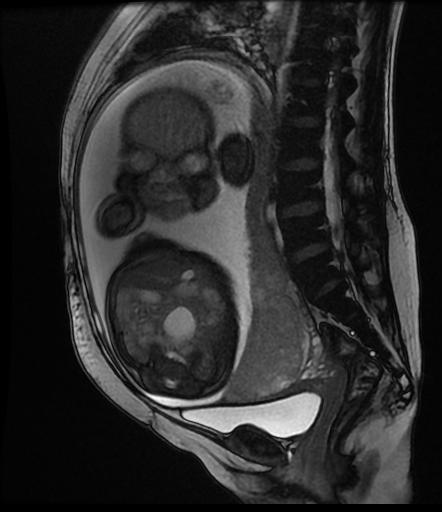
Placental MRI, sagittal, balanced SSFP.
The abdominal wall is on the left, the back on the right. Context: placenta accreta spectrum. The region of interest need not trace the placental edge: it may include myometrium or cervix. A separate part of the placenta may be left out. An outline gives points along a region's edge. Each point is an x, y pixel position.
From top to bottom the placenta accreta region of interest covers roughly 60% of the picture. It takes up about 6% of the picture's area.
Placenta accreta region of interest: outline 255,91 272,114 275,148 265,215 287,273 313,320 325,354 323,363 343,370 345,385 338,403 311,391 225,402 257,311 246,215 257,171 252,133.